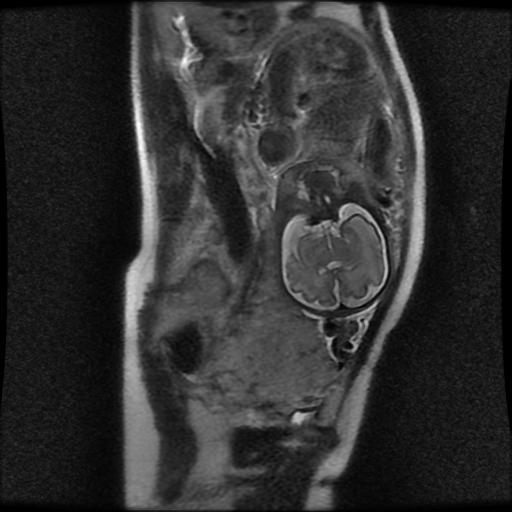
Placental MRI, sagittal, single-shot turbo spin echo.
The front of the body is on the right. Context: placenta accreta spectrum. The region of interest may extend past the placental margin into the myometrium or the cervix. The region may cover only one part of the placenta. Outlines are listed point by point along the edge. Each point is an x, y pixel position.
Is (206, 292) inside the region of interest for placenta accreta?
No, it lies outside the region.
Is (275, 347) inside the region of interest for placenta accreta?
Yes, it is inside.
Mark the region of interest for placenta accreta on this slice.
Region of interest for placenta accreta: outline 273,217 248,285 204,361 201,382 208,403 251,420 313,408 337,379 338,366 315,321 296,314 281,289.